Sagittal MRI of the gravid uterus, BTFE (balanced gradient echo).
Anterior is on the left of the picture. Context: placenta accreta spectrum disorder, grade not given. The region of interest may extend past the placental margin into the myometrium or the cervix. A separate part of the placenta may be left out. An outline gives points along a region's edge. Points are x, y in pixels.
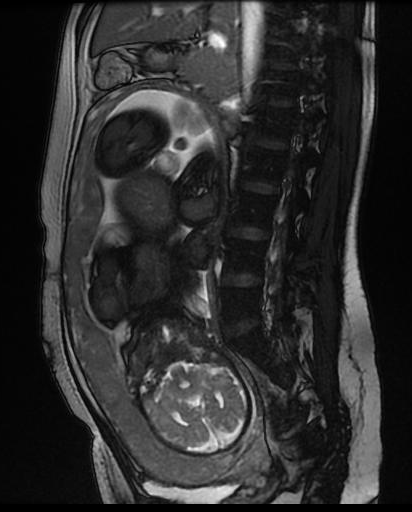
The placenta accreta region of interest fills about 5% of the picture. At its thickest the region measures about 10% of its long extent.
Placenta accreta region of interest: outline (97, 115) (89, 150) (90, 167) (102, 208) (90, 236) (80, 284) (87, 319) (97, 335) (112, 347) (123, 387) (146, 434) (173, 461) (212, 462) (230, 457) (261, 436) (249, 453) (225, 475) (199, 489) (173, 489) (150, 480) (134, 461) (116, 426) (93, 395) (66, 324) (65, 223) (72, 197) (72, 173) (82, 142).